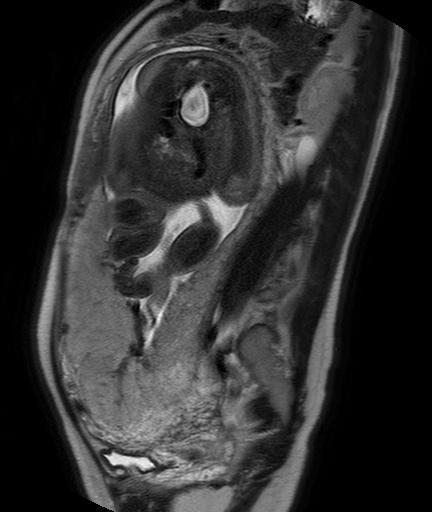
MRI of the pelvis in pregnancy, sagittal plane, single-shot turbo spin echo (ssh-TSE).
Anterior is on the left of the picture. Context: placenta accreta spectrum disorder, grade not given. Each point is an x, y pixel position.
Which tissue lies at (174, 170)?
Fetal trunk.
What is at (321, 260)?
Paraspinal muscle.
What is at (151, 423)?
Placenta.
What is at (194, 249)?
Fetal limb.